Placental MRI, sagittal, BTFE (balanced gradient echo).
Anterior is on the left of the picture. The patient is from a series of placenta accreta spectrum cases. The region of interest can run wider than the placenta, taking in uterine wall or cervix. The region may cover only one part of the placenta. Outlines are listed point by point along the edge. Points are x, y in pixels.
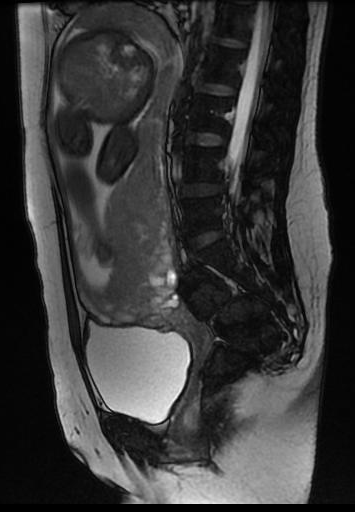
Placental region of interest: outline 168,105 164,159 178,256 177,304 159,325 108,326 91,318 82,303 106,292 113,271 108,207 136,165 138,125.
The region fills about 6% of the picture. It spans about 45% of the picture's height.